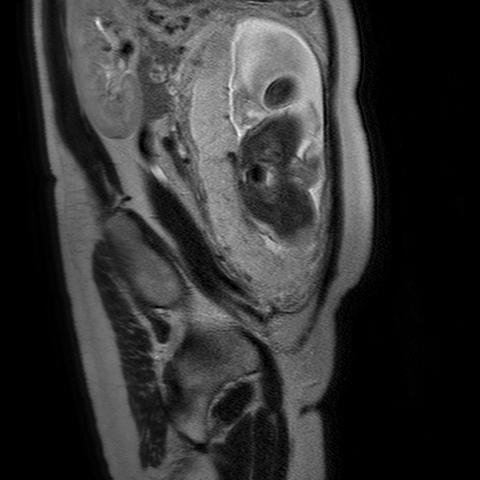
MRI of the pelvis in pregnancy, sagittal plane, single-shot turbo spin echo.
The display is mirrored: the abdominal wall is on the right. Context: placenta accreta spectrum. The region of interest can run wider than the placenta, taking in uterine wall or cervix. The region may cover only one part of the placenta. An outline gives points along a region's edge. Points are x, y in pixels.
From top to bottom the region of interest for placenta accreta covers roughly 60% of the picture.
Region of interest for placenta accreta: outline 227,16 198,31 180,50 176,94 185,156 201,223 224,268 262,309 286,310 306,305 321,249 271,253 239,219 230,179 237,134 228,116 232,26.